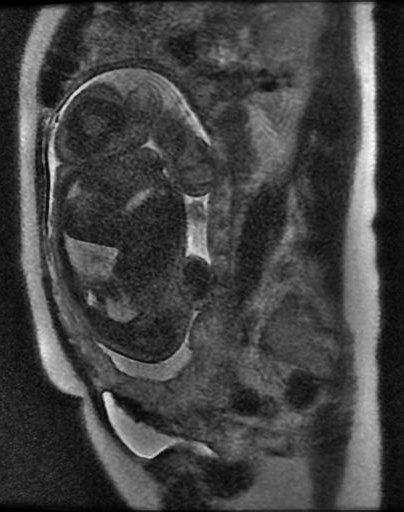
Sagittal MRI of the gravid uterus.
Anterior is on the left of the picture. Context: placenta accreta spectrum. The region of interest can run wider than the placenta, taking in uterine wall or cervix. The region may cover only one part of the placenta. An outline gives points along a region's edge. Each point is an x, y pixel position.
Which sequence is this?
Single-shot TSE.
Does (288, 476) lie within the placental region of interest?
No, it lies outside the region.
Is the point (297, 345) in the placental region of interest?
No, it lies outside the region.
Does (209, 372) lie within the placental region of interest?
Yes, it is inside.
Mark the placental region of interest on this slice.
Placental region of interest: outline (223, 186) (229, 192) (226, 243) (229, 405) (224, 429) (209, 438) (138, 423) (113, 393) (98, 389) (80, 356) (54, 293) (54, 272) (86, 333) (112, 359) (133, 376) (152, 381) (171, 379) (192, 362) (193, 330) (208, 298) (215, 258) (214, 204).